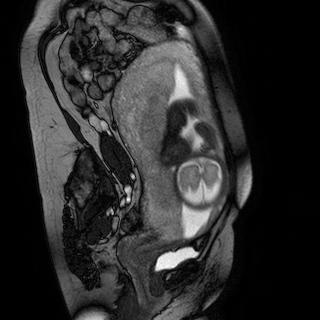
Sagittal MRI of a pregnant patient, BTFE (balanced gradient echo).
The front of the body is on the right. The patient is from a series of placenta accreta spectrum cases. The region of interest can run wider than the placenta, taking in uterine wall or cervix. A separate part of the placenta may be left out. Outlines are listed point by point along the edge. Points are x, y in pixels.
Measurements: From top to bottom the placenta accreta region of interest covers roughly 70% of the picture.
Placenta accreta region of interest: outline (158, 45) (142, 50) (124, 68) (111, 102) (111, 114) (140, 175) (140, 229) (120, 238) (116, 250) (128, 270) (159, 251) (181, 244) (180, 202) (173, 191) (171, 172) (157, 157) (173, 62) (169, 51).